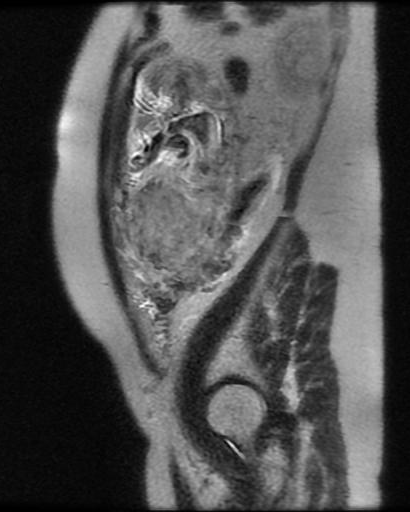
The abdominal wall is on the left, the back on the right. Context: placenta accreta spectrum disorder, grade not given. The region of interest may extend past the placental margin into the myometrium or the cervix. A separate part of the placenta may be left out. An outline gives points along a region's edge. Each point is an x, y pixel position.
MRI of the pelvis in pregnancy, sagittal plane, single-shot turbo spin echo (ssh-TSE).
Placental region of interest: outline 229,137 235,148 222,260 163,308 134,279 115,209 142,183 191,181 198,165.
From top to bottom the region covers roughly 35% of the picture. It takes up about 6% of the picture's area.